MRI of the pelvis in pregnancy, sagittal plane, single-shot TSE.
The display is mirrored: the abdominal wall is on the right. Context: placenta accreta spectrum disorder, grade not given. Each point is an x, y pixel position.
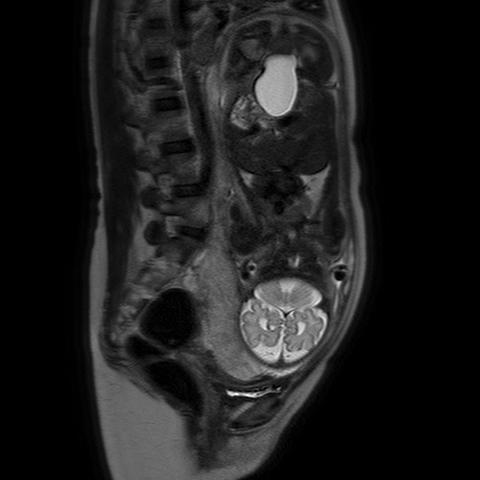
Position of the fetal trunk: (276, 90) and (318, 148).
Position of the placenta: (220, 292).
Position of the rectum or sigmoid colon: (169, 321).
Position of the fetal brain: (292, 347).